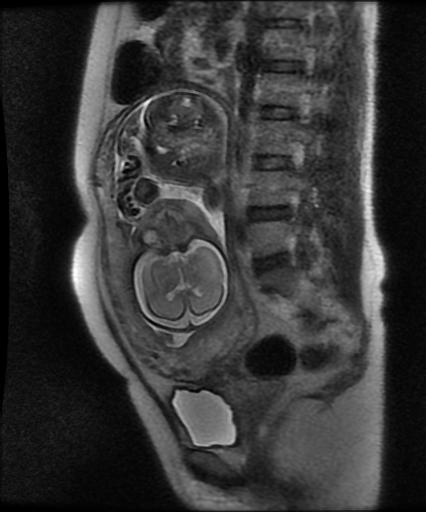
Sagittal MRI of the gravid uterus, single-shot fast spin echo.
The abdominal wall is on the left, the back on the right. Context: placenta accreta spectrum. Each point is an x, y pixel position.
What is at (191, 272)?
Fetal brain.
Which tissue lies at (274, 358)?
Rectum or sigmoid colon.
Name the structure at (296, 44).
Maternal vertebral body.
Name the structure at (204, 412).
Maternal bladder.
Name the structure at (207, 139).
Fetal trunk.